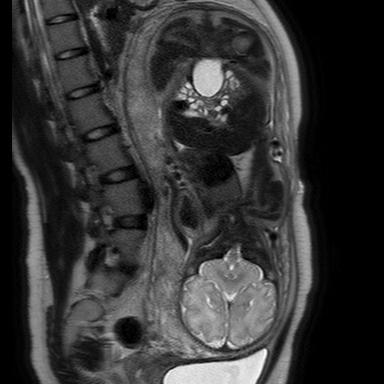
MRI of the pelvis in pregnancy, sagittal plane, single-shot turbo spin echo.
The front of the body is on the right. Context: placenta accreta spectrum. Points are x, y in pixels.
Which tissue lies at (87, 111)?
Maternal vertebral body.
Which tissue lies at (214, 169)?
Fetal trunk.
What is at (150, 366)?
Cervix.
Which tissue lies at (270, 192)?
Fetal limb.
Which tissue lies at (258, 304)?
Fetal brain.